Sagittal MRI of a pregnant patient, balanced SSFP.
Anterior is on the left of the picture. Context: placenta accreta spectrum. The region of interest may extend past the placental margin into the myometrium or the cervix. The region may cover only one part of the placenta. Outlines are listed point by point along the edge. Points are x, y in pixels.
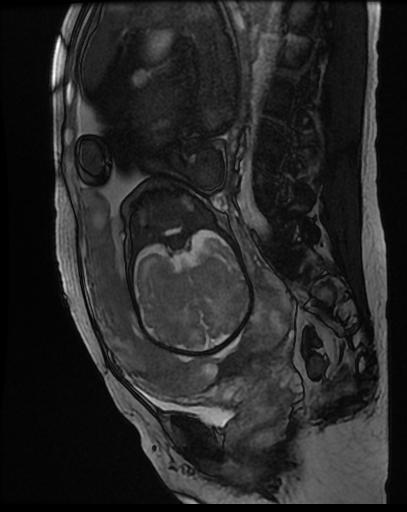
The placental region of interest spans about 45% of the picture's height. It fills about 9% of the picture.
{"placental region of interest": "outline 84,189 104,195 113,217 119,219 120,258 133,321 153,347 182,360 222,359 238,347 251,320 256,289 236,234 232,207 236,208 247,234 272,262 292,298 288,364 299,379 299,398 285,419 257,420 244,410 179,405 152,397 134,383 109,347 86,292 80,235"}